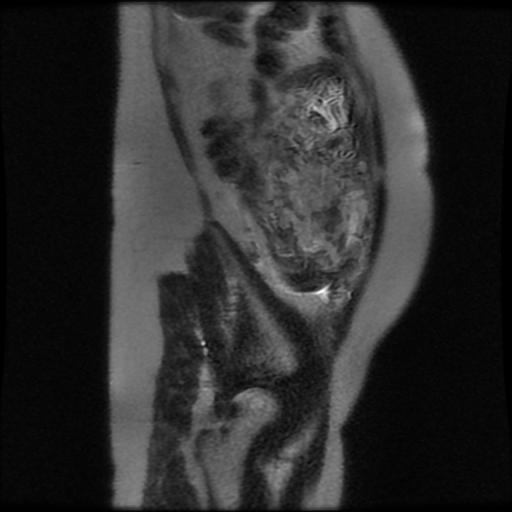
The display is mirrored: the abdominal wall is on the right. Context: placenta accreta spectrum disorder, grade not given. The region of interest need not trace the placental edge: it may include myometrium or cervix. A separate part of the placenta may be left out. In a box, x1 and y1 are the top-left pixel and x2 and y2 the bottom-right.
MRI of the pelvis in pregnancy, sagittal plane, single-shot turbo spin echo.
Position of the placental region of interest: box x1=263 y1=135 x2=370 y2=271.
Measurements: The region fills about 4% of the picture.